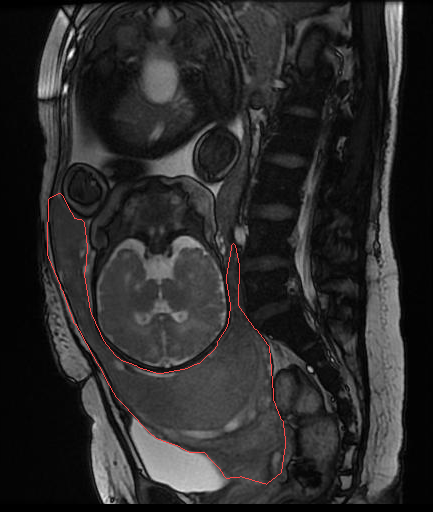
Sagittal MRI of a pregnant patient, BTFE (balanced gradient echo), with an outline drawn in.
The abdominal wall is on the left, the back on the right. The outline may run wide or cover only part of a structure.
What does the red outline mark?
The placenta accreta region of interest. It takes up about 9% of the picture's area.